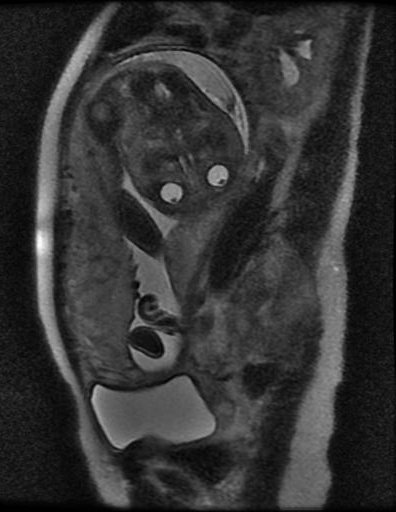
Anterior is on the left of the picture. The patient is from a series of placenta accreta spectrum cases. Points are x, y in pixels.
Sagittal MRI of the gravid uterus, single-shot fast spin echo.
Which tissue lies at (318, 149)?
Paraspinal muscle.
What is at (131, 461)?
Pubic bone.
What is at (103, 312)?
Placenta.
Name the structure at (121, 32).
Maternal bowel.
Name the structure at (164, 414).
Maternal bladder.